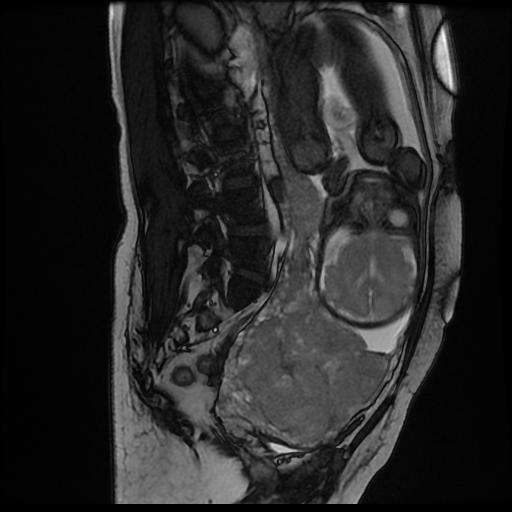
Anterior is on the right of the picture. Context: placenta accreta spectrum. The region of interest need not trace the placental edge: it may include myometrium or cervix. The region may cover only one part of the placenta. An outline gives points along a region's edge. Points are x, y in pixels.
Placental MRI, sagittal, balanced turbo field echo.
Position of the placenta accreta region of interest: outline 279,159 291,226 284,269 235,342 218,399 222,410 259,433 311,446 369,406 391,365 388,354 367,351 355,329 335,326 319,308 312,264 320,195.
Measurements: The region takes up about 8% of the picture's area. It spans about 55% of the picture's height.